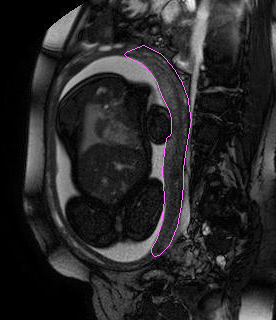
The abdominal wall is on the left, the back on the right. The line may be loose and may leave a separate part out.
Sagittal MRI of a pregnant patient, balanced turbo field echo, with an outline drawn in.
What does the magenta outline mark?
The region of interest for placenta accreta. It is at most about 10% as thick as it is long.